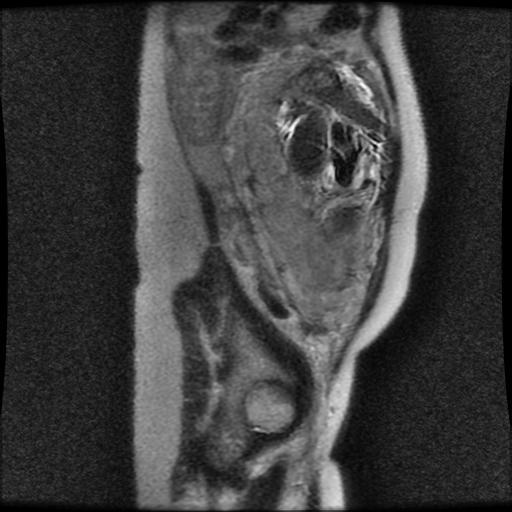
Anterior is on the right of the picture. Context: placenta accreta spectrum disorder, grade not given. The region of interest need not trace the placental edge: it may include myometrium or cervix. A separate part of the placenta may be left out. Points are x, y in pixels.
Placental MRI, sagittal.
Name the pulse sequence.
Single-shot turbo spin echo (ssh-TSE).
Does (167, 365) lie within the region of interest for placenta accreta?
No.
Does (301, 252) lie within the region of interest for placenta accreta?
Yes, it lies within the region.